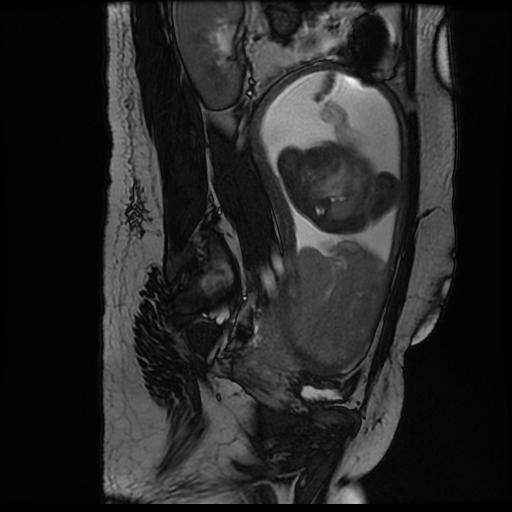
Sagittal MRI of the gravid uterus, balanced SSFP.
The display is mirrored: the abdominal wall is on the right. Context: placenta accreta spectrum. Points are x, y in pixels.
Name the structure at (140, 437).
Subcutaneous fat.
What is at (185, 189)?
Paraspinal muscle.
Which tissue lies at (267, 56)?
Maternal bowel.
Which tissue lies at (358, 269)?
Placenta.
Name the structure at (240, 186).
Iliopsoas muscle.